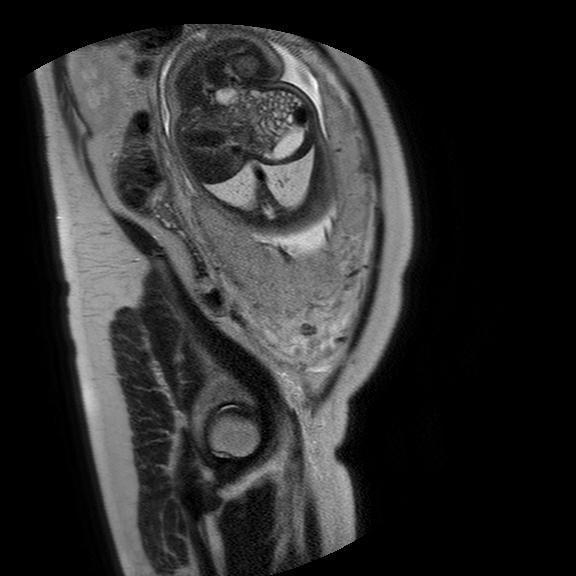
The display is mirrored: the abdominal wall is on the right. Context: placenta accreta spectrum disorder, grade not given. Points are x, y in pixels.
Sagittal MRI of a pregnant patient, single-shot turbo spin echo.
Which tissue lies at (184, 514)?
Hip or thigh muscle.
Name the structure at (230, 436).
Femoral head.
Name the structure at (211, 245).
Placenta.
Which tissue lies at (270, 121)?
Fetal trunk.